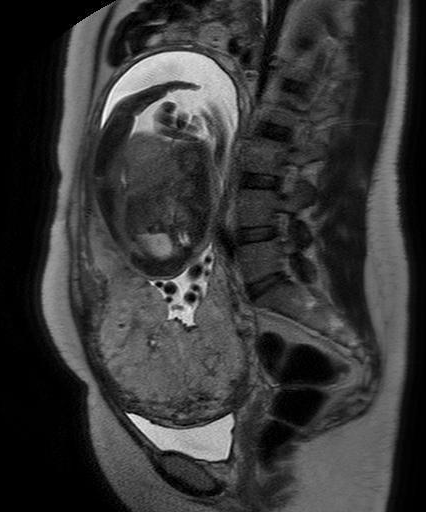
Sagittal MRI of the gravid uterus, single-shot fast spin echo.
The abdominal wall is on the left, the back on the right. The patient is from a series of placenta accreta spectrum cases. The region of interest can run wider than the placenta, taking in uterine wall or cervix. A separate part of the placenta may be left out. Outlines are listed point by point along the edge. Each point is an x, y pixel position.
Position of the placental region of interest: outline 83,208 122,260 158,293 166,320 190,329 205,301 215,242 255,315 258,368 270,383 258,416 248,415 244,405 179,425 121,402 87,333 78,213.
Measurements: From top to bottom the region covers roughly 40% of the picture.